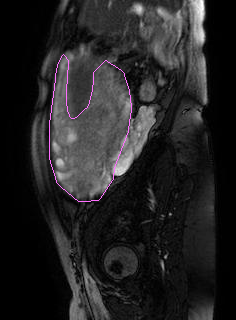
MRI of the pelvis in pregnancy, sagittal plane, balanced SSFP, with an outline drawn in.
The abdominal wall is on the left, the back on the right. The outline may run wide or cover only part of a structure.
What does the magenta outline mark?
The region of interest for placenta accreta. It fills about 10% of the picture. From top to bottom the region covers roughly 45% of the picture.